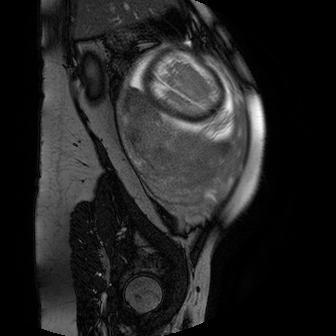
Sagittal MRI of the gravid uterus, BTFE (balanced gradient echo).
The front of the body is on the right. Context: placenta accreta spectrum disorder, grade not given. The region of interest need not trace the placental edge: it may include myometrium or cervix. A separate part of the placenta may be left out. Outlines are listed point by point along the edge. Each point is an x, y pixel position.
- The placenta accreta region of interest takes up about 7% of the picture's area.
- At its thickest the region measures about 45% of its long extent.
Position of the placenta accreta region of interest: outline (124, 84) (120, 84) (114, 105) (117, 128) (130, 162) (159, 200) (202, 201) (215, 198) (233, 183) (239, 158) (233, 141) (212, 143) (194, 133) (166, 128) (140, 94).